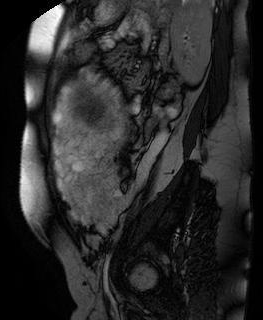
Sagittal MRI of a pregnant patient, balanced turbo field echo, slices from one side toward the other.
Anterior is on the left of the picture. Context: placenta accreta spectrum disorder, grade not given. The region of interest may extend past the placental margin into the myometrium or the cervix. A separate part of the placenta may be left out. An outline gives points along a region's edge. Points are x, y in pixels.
Image 1: region of interest for placenta accreta, outline 115,145 113,158 119,178 120,207 114,222 102,232 95,222 86,225 72,219 66,197 60,189 60,182 94,169 111,154.
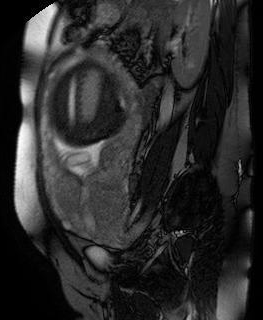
Image 2: region of interest, outline 134,86 141,128 129,175 128,217 120,243 107,246 67,229 56,215 44,189 42,145 47,128 59,159 78,178 85,179 97,167 103,147 126,125 125,91.
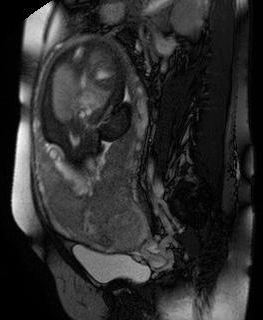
Image 3: region of interest, outline 141,119 146,128 135,190 138,205 147,217 150,247 138,261 131,254 90,249 55,229 43,205 33,142 37,126 44,148 64,181 71,180 79,196 93,196 111,143.
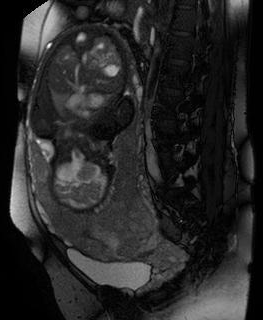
Image 4: region of interest, outline 141,116 144,164 164,246 148,259 97,259 66,245 44,223 31,186 29,139 44,161 47,191 56,203 79,214 92,213 108,200 116,180 117,137.
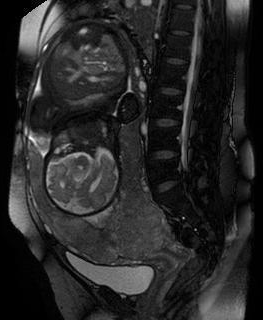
Image 5: region of interest, outline 140,120 143,140 142,177 149,198 162,212 172,239 185,246 190,253 179,266 169,270 150,263 96,264 74,254 42,224 29,191 26,136 41,157 41,188 52,206 65,216 79,218 97,229 102,229 122,191 122,127.
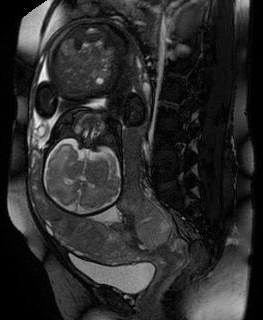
Image 6: region of interest, outline 129,128 145,130 139,144 150,192 174,218 185,240 184,260 171,270 150,259 121,264 86,259 52,238 31,204 28,170 31,153 37,148 41,190 58,211 109,229 124,223 124,214 117,207 127,186 124,132.
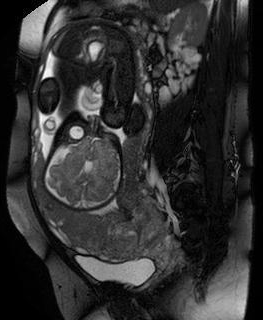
Image 7: region of interest, outline 126,138 143,138 147,141 138,163 138,172 154,206 170,229 147,257 108,262 62,244 49,228 36,204 32,181 33,150 36,149 41,155 43,189 55,202 77,214 103,218 116,215 119,210 117,198 125,176.
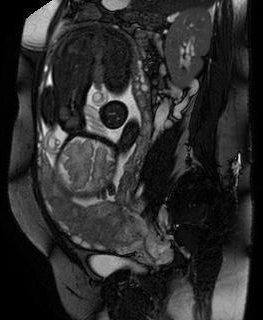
Image 8: region of interest, outline 39,144 60,193 83,208 112,202 116,197 124,164 130,158 141,156 141,172 134,202 147,224 151,251 140,261 116,253 87,249 73,241 50,216 43,201 37,180 36,150.
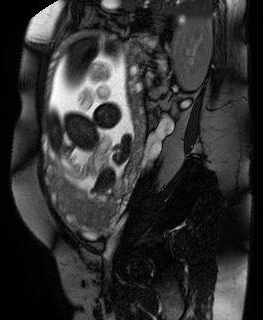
Image 9: region of interest, outline 48,159 70,183 100,202 105,202 114,194 120,180 124,177 127,179 129,200 107,233 86,238 68,227 50,192 46,177.
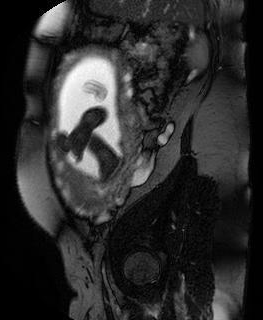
Image 10: region of interest, outline 56,163 67,163 88,178 113,183 124,201 109,206 109,215 94,222 90,214 79,212 64,195 54,171.